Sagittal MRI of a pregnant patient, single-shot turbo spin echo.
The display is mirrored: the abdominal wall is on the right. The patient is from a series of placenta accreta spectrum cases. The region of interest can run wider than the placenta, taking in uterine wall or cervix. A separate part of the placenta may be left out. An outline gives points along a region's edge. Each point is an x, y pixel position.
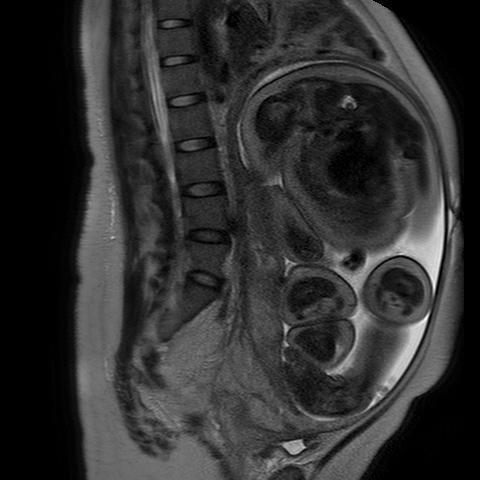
{"region of interest for placenta accreta": "outline 232,160 240,198 241,303 217,375 215,405 227,436 310,431 312,423 294,407 280,379 281,266 262,227 255,182"}
The region fills about 5% of the picture.